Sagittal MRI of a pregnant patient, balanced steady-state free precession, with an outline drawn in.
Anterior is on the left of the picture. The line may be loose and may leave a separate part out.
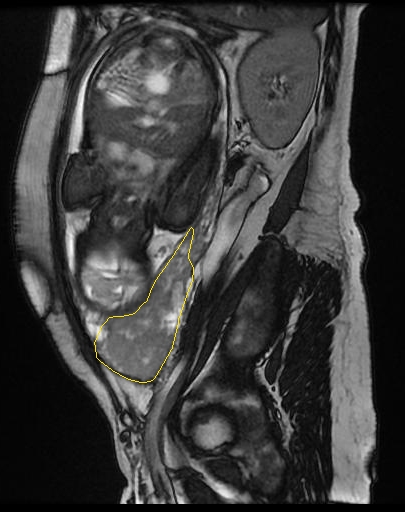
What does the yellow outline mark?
The placental region of interest. It fills about 3% of the picture. At its thickest the region measures about 40% of its long extent.